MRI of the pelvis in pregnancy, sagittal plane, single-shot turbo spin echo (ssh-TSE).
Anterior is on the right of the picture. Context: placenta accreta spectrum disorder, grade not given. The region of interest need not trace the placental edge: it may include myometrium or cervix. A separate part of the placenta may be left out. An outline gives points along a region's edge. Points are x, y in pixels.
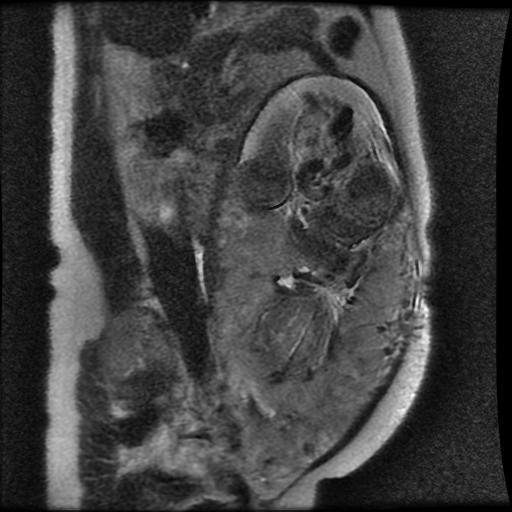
Placenta accreta region of interest: outline 223,168 210,235 220,368 243,442 263,465 287,477 301,472 314,448 347,425 382,385 413,320 412,232 402,222 379,237 362,284 346,305 341,340 324,367 304,379 270,383 256,372 247,347 251,317 273,281 298,269 298,260 265,217 233,199.
Measurements: The region takes up about 11% of the picture's area. It spans about 60% of the picture's height.